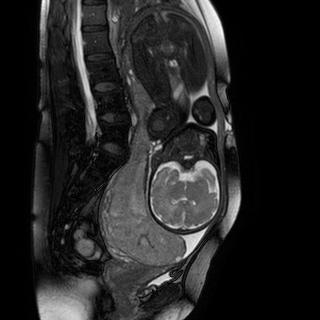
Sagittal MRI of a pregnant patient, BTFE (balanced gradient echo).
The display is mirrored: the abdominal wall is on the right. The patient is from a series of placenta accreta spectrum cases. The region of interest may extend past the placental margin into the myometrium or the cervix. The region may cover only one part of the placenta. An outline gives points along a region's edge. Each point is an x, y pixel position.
Measurements: The region of interest for placenta accreta is at most about 30% as thick as it is long. From top to bottom the region covers roughly 65% of the picture.
Region of interest for placenta accreta: outline 136,80 132,81 132,99 137,122 130,157 112,175 98,207 100,233 111,257 105,262 103,276 106,285 114,290 137,285 167,269 184,251 179,237 153,223 144,205 144,125 150,101.